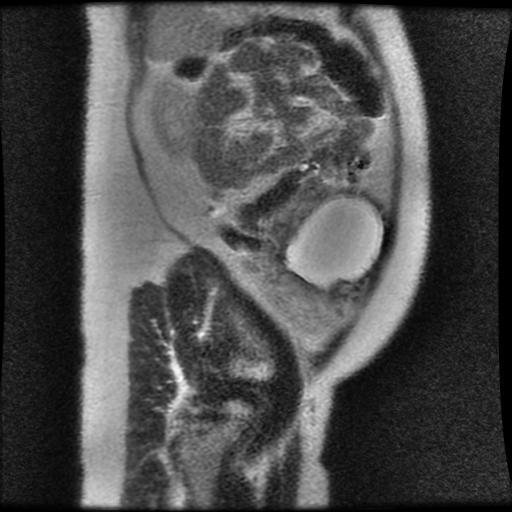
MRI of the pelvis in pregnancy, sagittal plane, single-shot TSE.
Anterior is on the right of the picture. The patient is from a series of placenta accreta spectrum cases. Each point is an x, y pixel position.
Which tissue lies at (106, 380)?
Subcutaneous fat.
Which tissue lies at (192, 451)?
Gluteal muscle.